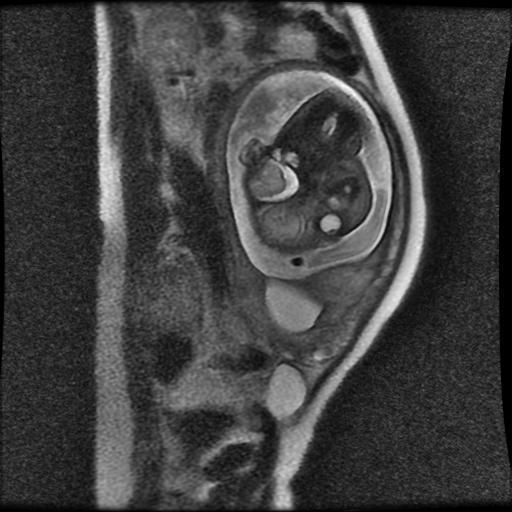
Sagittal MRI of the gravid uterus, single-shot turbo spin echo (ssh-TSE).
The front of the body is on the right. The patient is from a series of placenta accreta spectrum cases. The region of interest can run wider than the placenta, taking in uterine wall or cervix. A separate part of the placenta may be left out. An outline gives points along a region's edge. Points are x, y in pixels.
Position of the region of interest for placenta accreta: outline 388,223 368,258 289,280 325,302 313,326 296,334 277,328 267,315 265,280 230,234 234,301 251,334 266,349 299,360 320,361 346,345 392,268.
From top to bottom the region covers roughly 25% of the picture. It fills about 4% of the picture.